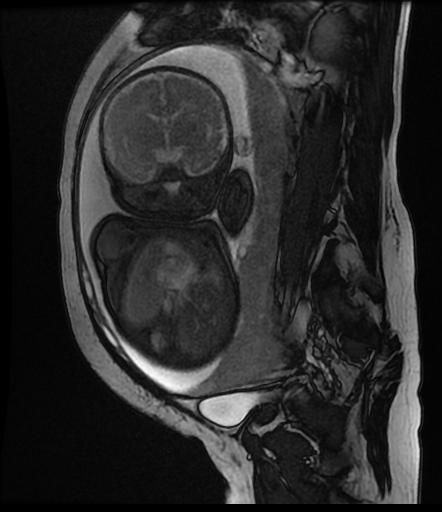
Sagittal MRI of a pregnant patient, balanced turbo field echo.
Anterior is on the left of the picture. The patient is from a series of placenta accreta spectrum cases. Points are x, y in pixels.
Position of the maternal kidney: (326, 31).
Position of the paraspinal muscle: (366, 64).
Position of the fetal brain: (188, 131).
Position of the iliopsoas muscle: (326, 148).
Position of the placenta: (254, 290).
Position of the fetal trunk: (144, 295) and (192, 340).
Position of the gluteal muscle: (368, 337).